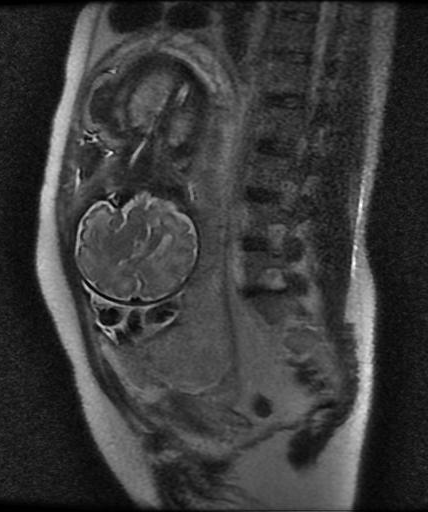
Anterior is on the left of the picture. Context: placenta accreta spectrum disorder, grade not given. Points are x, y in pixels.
Sagittal MRI of the gravid uterus, single-shot turbo spin echo (ssh-TSE).
Maternal vertebral body: (271, 80).
Fetal brain: (138, 268).
Placenta: (206, 334).